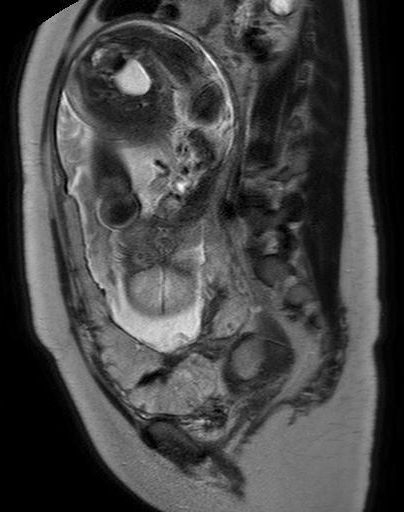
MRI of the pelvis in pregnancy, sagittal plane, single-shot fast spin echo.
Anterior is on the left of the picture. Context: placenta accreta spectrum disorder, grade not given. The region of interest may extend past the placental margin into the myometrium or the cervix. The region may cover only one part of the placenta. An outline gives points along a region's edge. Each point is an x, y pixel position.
Measurements: The placenta accreta region of interest takes up about 10% of the picture's area. It spans about 50% of the picture's height.
Placenta accreta region of interest: outline (222, 166) (226, 176) (217, 210) (289, 356) (278, 379) (247, 397) (222, 421) (140, 416) (91, 364) (92, 341) (65, 237) (64, 200) (72, 197) (75, 204) (83, 251) (110, 316) (131, 337) (175, 356) (202, 335) (208, 215).